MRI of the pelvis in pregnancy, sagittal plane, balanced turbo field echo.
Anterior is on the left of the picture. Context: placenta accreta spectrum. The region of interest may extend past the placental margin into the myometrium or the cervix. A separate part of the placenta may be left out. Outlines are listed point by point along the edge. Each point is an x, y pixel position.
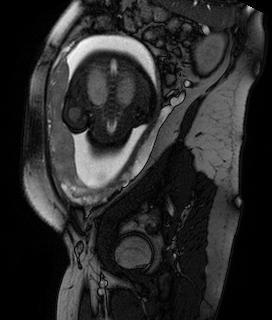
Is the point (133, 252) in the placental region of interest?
No, it is outside.
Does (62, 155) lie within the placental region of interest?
Yes, it is inside.
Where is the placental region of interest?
Placental region of interest: outline 58,51 62,51 67,71 60,122 70,132 74,168 84,185 105,189 96,202 83,205 67,195 53,171 47,130 47,88 52,60.